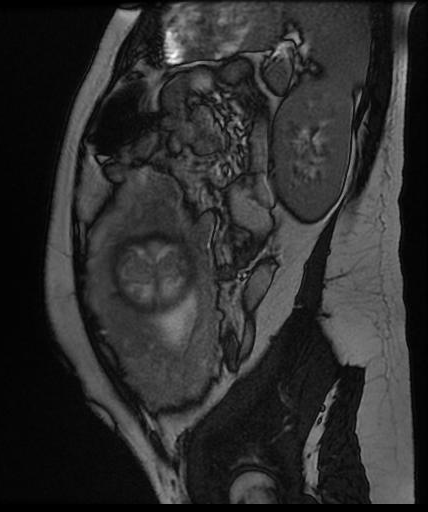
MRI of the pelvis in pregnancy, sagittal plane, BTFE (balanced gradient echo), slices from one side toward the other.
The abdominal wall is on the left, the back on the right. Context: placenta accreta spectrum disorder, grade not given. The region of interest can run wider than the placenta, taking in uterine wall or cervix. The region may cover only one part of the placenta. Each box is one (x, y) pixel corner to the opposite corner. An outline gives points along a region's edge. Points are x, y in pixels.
Image 1: region of interest for placenta accreta, outline 111,282 173,349 194,325 198,292 212,283 222,314 215,321 220,358 196,403 154,413 124,384 97,324 95,305.
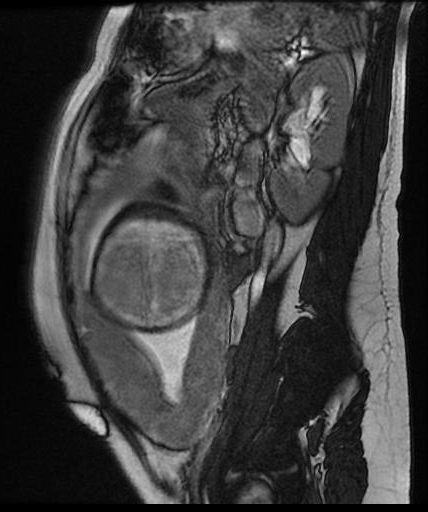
Image 2: region of interest, outline 219,266 231,308 222,389 198,439 180,450 141,430 105,392 78,337 71,298 80,291 148,364 163,401 178,406 192,335.
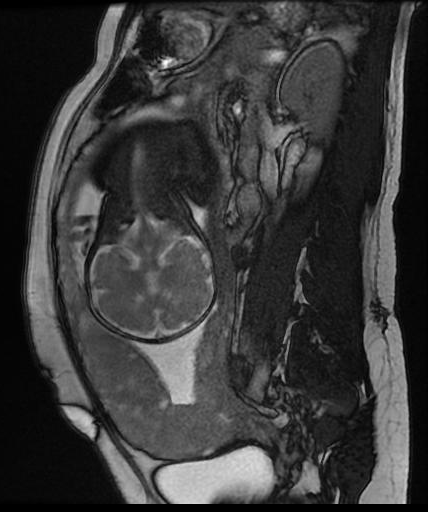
Image 3: region of interest, outline 77,288 99,328 144,358 174,404 195,402 202,353 218,332 230,334 229,386 263,417 265,440 175,461 131,447 98,401 75,345.
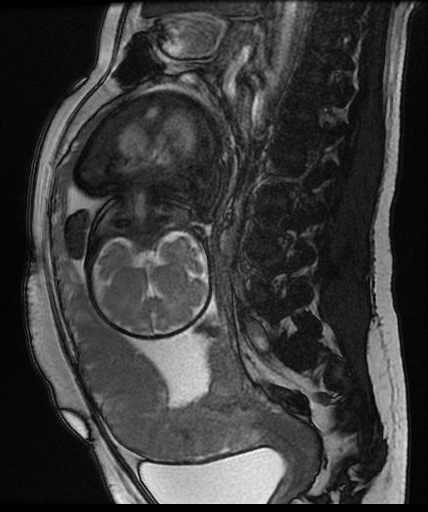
Image 4: region of interest, outline 62,267 81,284 95,317 150,360 166,385 167,409 190,406 207,394 214,377 212,345 222,343 255,386 320,435 289,458 258,445 197,463 150,460 122,445 76,371 58,286.
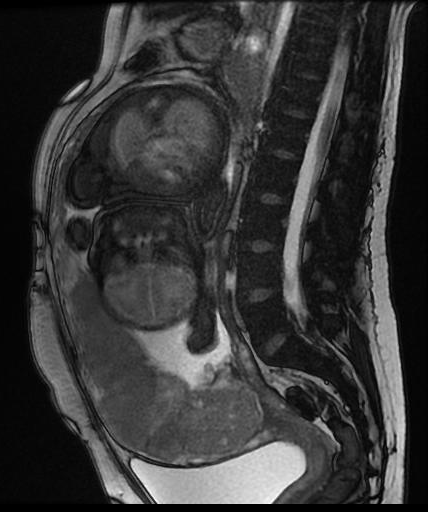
Image 5: region of interest, outline 89,283 104,316 140,345 161,374 167,372 164,378 184,380 190,391 207,387 231,367 238,331 265,384 319,433 318,450 307,458 300,444 276,438 190,465 126,449 84,385 67,326 74,287.
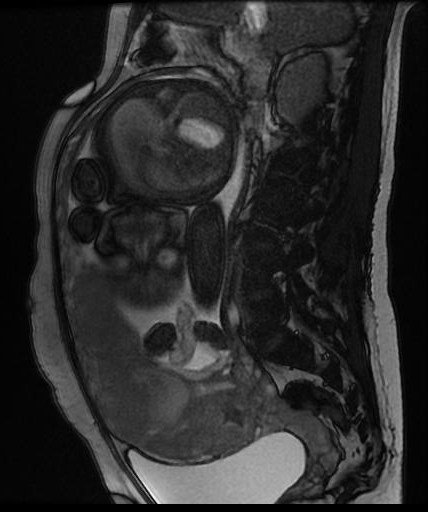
Image 6: region of interest, outline 82,270 96,271 137,333 145,358 159,371 175,367 199,390 238,374 238,331 292,410 324,425 318,450 307,458 304,438 276,431 190,465 158,461 115,436 84,385 68,315.
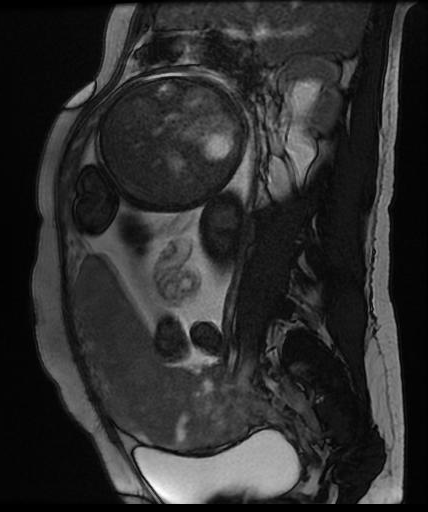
Image 7: region of interest, outline 82,254 102,258 159,359 171,369 195,376 214,370 253,388 274,404 276,418 219,445 184,452 144,446 109,422 72,326 68,287.
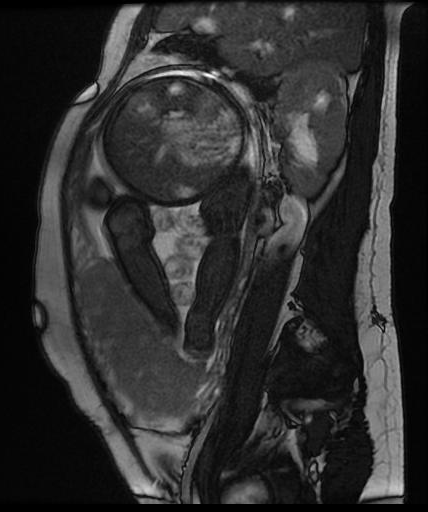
Image 8: region of interest, outline 104,258 179,359 205,363 220,374 212,408 185,432 132,426 109,396 74,295 75,272.
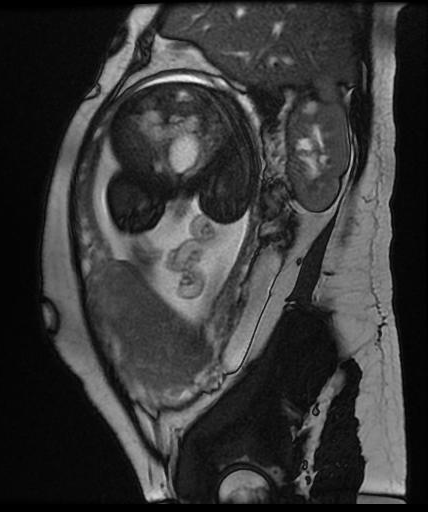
Image 9: region of interest, outline 110,260 125,260 203,335 223,370 217,389 200,390 192,402 177,407 146,404 127,395 99,333 89,296 90,274 99,262.
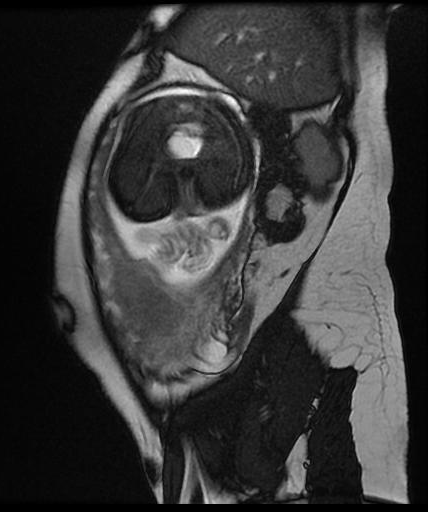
Image 10: region of interest, box (104, 258) to (214, 376).